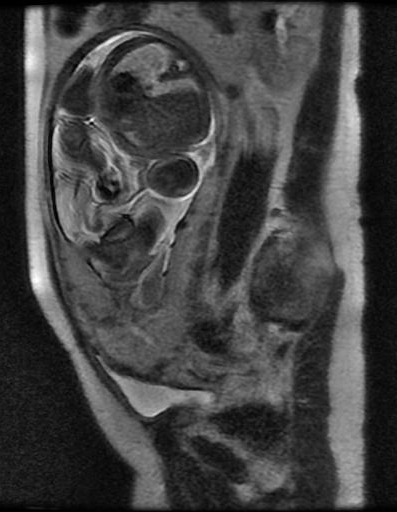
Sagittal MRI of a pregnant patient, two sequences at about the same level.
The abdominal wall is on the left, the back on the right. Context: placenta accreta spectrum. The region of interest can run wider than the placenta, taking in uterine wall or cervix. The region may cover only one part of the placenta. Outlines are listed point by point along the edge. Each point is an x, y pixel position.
Image 1, single-shot fast spin echo: region of interest for placenta accreta, outline 214,170 221,177 194,280 189,323 193,339 218,354 227,374 215,388 199,391 169,387 108,368 84,335 61,287 54,216 96,273 120,297 136,307 150,308 164,296 180,223.
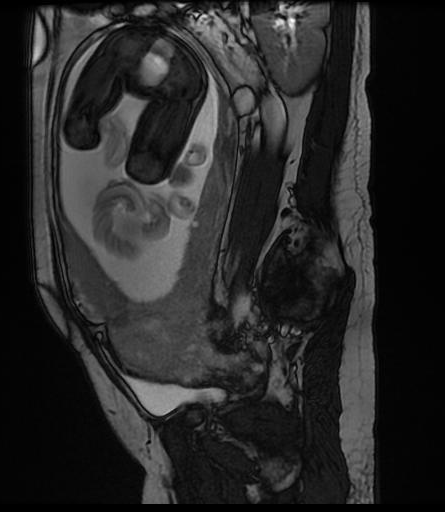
Image 2, balanced turbo field echo: region of interest, outline 217,159 225,179 227,206 212,286 211,335 220,348 251,350 262,371 246,390 146,382 130,375 120,362 107,324 94,322 71,296 56,202 75,237 120,291 130,299 152,304 175,290 194,214.